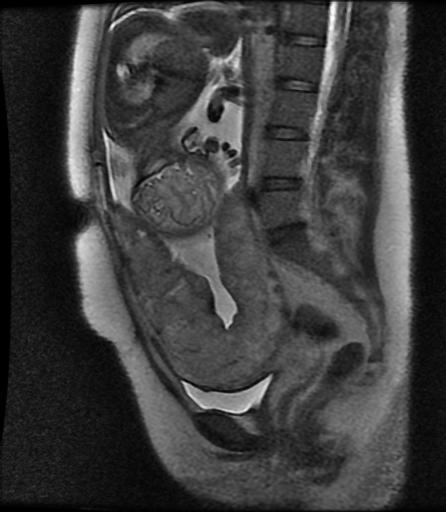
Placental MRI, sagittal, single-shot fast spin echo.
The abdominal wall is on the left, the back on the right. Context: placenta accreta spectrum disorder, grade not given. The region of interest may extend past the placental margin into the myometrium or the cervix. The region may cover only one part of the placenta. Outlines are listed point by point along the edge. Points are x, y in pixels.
Position of the placenta accreta region of interest: outline 242,182 289,326 272,372 239,390 205,389 178,375 142,324 111,205 150,229 181,268 207,282 212,312 227,330 237,299 220,279 215,229 224,197.
Measurements: The region takes up about 9% of the picture's area.